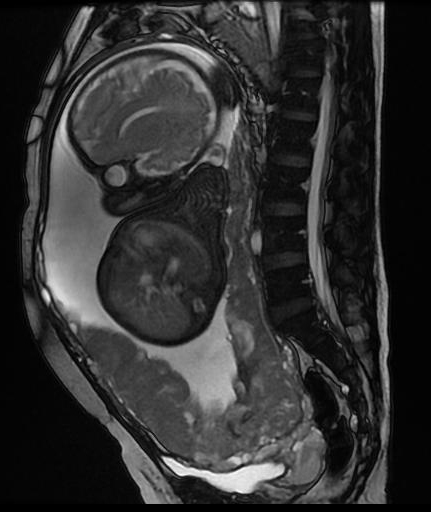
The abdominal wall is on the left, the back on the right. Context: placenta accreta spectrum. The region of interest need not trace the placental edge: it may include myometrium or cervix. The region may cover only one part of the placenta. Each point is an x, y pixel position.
MRI of the pelvis in pregnancy, sagittal plane, balanced SSFP.
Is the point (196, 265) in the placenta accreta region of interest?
No, it lies outside the region.
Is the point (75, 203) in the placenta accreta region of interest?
No, it lies outside the region.
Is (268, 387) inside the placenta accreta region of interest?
Yes, it is inside.